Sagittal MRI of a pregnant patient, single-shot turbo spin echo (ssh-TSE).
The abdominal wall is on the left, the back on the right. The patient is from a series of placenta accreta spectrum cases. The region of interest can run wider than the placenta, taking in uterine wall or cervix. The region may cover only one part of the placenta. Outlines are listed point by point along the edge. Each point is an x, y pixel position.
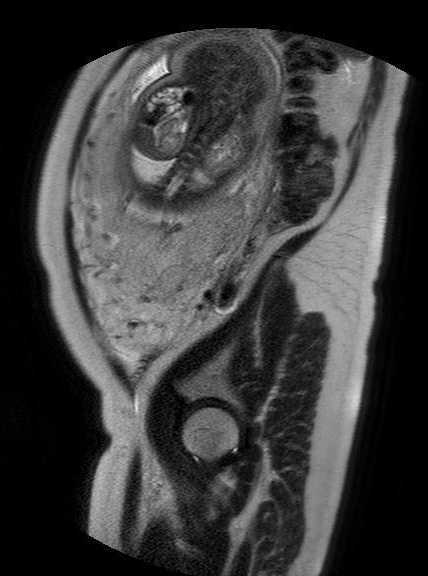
Placental region of interest: outline (123, 73) (114, 178) (123, 202) (143, 218) (174, 223) (205, 214) (235, 195) (262, 154) (275, 153) (270, 188) (204, 310) (170, 347) (133, 353) (88, 303) (72, 222) (78, 145) (101, 95).
- The region takes up about 10% of the picture's area.
- It spans about 50% of the picture's height.